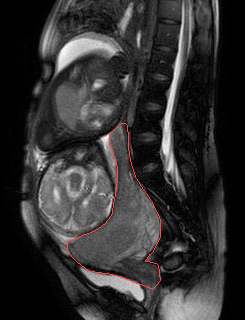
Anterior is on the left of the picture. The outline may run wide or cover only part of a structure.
Sagittal MRI of a pregnant patient, balanced turbo field echo, with an outline drawn in.
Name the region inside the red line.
The placental region of interest. It is at most about 35% as thick as it is long.